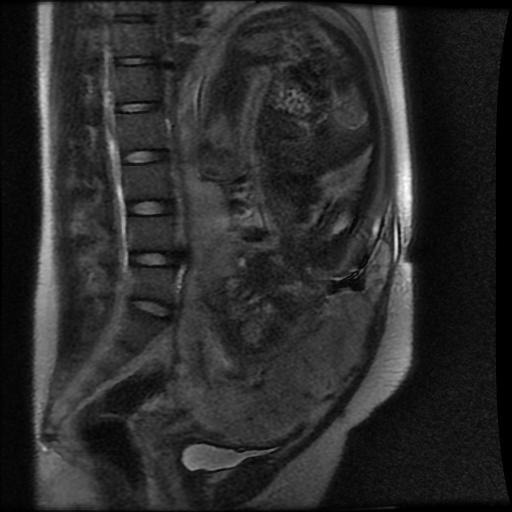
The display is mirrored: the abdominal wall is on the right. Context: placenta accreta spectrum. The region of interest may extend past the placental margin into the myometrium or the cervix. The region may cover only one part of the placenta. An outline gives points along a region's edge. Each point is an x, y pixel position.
Sagittal MRI of a pregnant patient, single-shot turbo spin echo.
From top to bottom the region of interest for placenta accreta covers roughly 65% of the picture. It fills about 10% of the picture.
Position of the region of interest for placenta accreta: outline 182,133 188,233 176,360 170,382 135,425 144,452 160,457 202,444 273,448 315,424 341,395 362,352 369,300 354,291 330,293 257,368 236,378 212,372 202,344 200,270 225,222 223,196 198,176 192,138.